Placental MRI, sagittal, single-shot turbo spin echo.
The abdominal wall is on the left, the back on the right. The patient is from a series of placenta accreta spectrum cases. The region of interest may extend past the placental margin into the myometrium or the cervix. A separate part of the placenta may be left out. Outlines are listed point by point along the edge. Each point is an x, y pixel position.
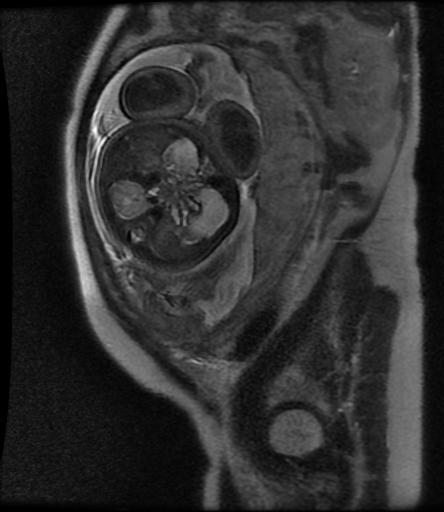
Measurements: From top to bottom the placenta accreta region of interest covers roughly 60% of the picture. It is at most about 20% as thick as it is long.
Position of the placenta accreta region of interest: outline 234,43 246,44 278,64 300,87 322,148 322,187 305,231 266,304 243,319 236,340 217,354 186,346 207,340 220,330 254,289 266,147 253,86 238,63 231,47.